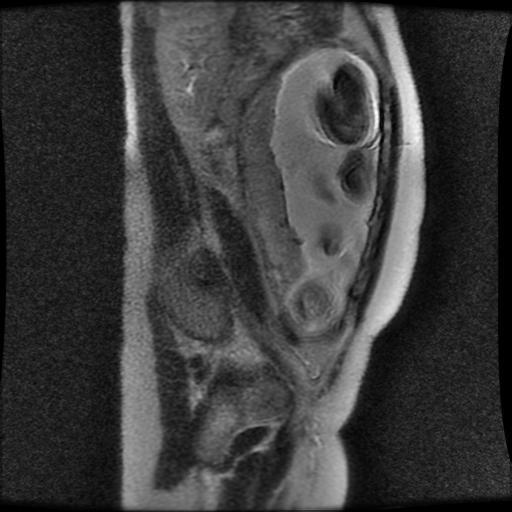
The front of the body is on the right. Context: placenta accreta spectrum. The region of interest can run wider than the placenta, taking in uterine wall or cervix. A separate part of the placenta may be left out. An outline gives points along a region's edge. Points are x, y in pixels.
Sagittal MRI of the gravid uterus, single-shot turbo spin echo (ssh-TSE).
The placenta accreta region of interest fills about 3% of the picture. From top to bottom the region covers roughly 45% of the picture.
Position of the placenta accreta region of interest: outline 275,77 245,112 241,156 250,216 278,314 283,293 303,274 304,261 290,235 281,180 268,145.